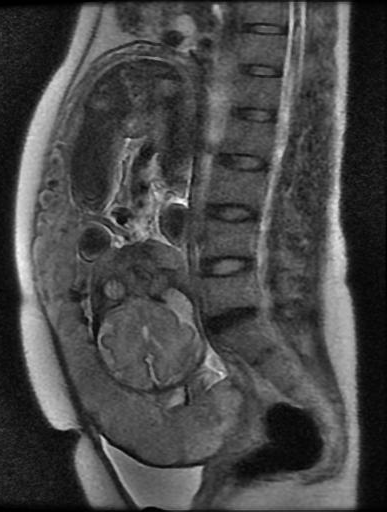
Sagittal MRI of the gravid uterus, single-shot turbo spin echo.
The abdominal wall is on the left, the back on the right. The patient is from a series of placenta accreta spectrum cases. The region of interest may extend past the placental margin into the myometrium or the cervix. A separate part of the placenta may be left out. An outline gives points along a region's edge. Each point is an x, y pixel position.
The placental region of interest spans about 60% of the picture's height.
Placental region of interest: outline 65,168 75,223 71,295 94,356 119,387 173,411 218,387 236,364 251,387 251,422 235,451 185,464 144,462 122,449 77,396 32,259 37,228 56,201.